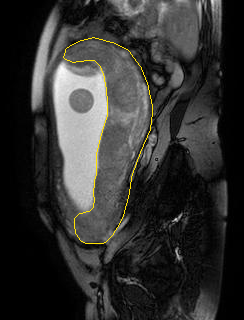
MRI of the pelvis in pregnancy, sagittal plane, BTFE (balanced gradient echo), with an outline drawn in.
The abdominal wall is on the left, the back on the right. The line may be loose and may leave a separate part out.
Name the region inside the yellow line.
The placental region of interest. It spans about 65% of the picture's height.